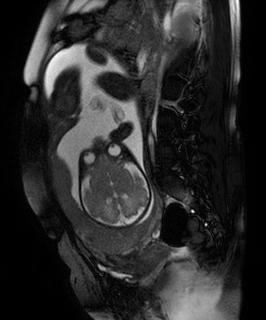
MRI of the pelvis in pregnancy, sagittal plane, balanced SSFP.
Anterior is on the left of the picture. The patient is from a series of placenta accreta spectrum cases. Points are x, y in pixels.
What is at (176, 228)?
Rectum or sigmoid colon.
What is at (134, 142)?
Amniotic fluid.
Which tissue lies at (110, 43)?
Maternal bowel.
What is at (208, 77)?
Paraspinal muscle.
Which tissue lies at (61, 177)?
Placenta.